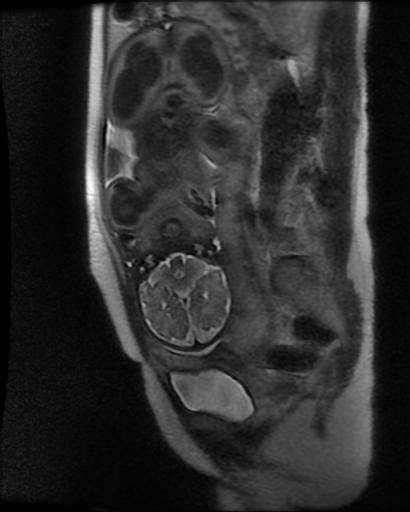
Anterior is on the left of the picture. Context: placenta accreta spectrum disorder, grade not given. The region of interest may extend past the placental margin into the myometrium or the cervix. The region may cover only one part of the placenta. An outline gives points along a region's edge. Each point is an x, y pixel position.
MRI of the pelvis in pregnancy, sagittal plane, single-shot turbo spin echo (ssh-TSE).
Region of interest for placenta accreta: outline (251, 139) (244, 170) (240, 217) (243, 243) (268, 311) (268, 337) (245, 362) (204, 366) (193, 372) (169, 369) (145, 340) (170, 355) (199, 357) (223, 343) (231, 326) (238, 295) (219, 233) (219, 182).
The region takes up about 3% of the picture's area. From top to bottom the region covers roughly 45% of the picture.